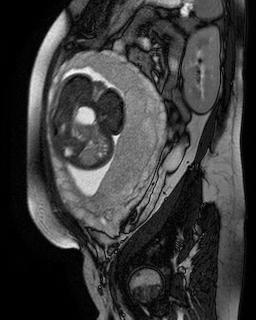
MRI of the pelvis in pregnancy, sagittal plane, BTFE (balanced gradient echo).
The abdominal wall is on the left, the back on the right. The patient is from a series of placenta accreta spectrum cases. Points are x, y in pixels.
Maternal bowel: (84, 25).
Maternal kidney: (209, 53) and (193, 98).
Placenta: (125, 168) and (98, 207).
Gluteal muscle: (208, 244).